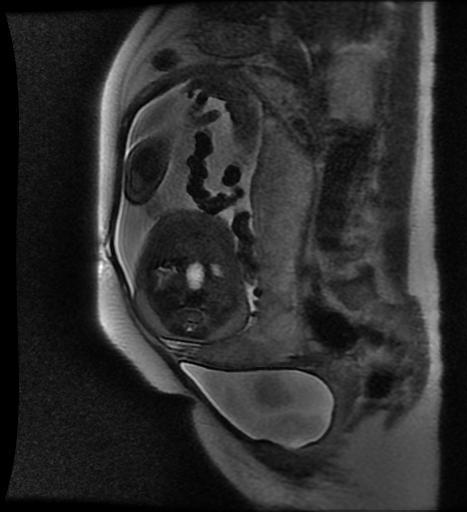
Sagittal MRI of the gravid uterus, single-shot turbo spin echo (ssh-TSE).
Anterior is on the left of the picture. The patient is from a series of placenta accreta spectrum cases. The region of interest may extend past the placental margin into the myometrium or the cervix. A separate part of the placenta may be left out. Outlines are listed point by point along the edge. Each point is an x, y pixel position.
The placental region of interest takes up about 6% of the picture's area. At its thickest the region measures about 20% of its long extent.
Position of the placental region of interest: outline 266,102 312,165 313,200 298,247 299,321 308,347 343,362 341,388 289,366 226,370 200,363 197,354 200,344 233,339 254,320 259,271 251,171 260,154.